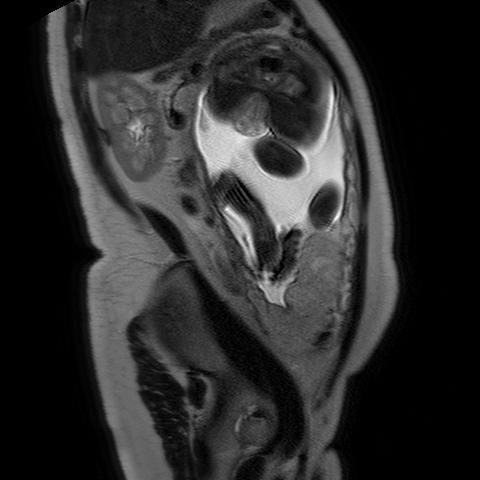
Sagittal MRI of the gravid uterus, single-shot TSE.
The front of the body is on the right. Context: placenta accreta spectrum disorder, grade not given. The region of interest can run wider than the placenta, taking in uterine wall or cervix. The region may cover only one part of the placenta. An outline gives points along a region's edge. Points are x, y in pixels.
Position of the placenta accreta region of interest: outline (338, 224) (307, 241) (298, 279) (285, 293) (286, 307) (270, 304) (256, 285) (249, 289) (249, 306) (267, 339) (286, 354) (323, 351) (336, 343) (343, 326) (354, 260).
At its thickest the region measures about 45% of its long extent. It takes up about 3% of the picture's area.